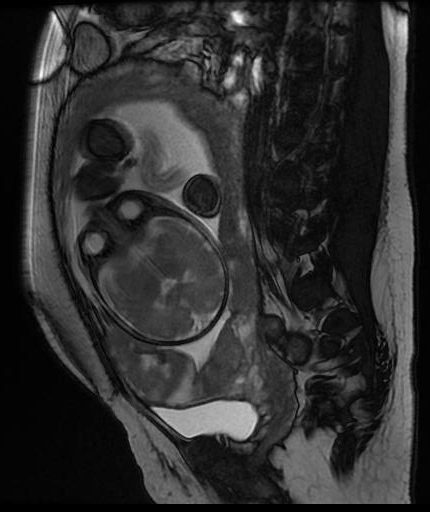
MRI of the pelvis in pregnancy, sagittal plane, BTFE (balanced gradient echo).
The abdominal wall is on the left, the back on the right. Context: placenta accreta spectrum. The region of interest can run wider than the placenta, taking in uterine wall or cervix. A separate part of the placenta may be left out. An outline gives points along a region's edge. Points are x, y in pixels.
Position of the placental region of interest: outline (169, 81) (211, 91) (238, 110) (261, 330) (272, 352) (290, 372) (290, 398) (272, 418) (248, 400) (222, 399) (180, 408) (158, 405) (134, 393) (98, 314) (152, 348) (190, 359) (195, 375) (228, 328) (233, 267) (220, 233) (222, 184) (208, 137) (169, 100).
- The region fills about 8% of the picture.